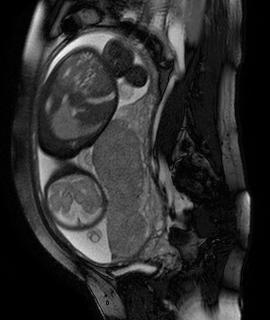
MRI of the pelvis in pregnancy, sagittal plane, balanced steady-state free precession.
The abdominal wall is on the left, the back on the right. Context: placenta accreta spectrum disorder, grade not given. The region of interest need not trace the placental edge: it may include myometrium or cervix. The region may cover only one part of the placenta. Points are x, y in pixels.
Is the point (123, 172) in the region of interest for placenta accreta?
Yes, it lies within the region.
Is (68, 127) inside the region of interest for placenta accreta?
No, it lies outside the region.
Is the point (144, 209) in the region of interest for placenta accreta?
Yes, it lies within the region.